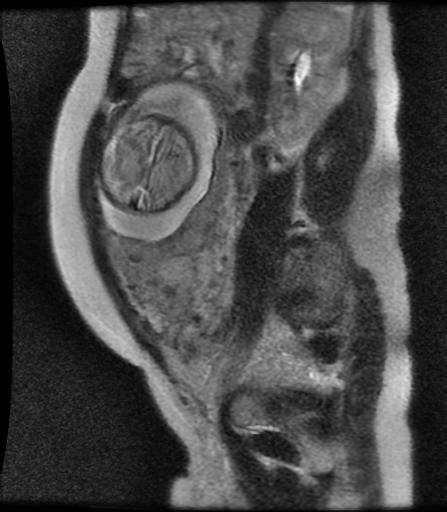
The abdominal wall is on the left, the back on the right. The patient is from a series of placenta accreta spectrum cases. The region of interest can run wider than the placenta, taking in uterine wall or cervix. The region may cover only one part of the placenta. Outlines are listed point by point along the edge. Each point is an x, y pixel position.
Placental MRI, sagittal, single-shot fast spin echo.
- The region of interest for placenta accreta fills about 5% of the picture.
Position of the region of interest for placenta accreta: outline (228, 128) (250, 177) (229, 252) (228, 285) (197, 329) (157, 330) (128, 293) (108, 234) (147, 244) (175, 234) (210, 188).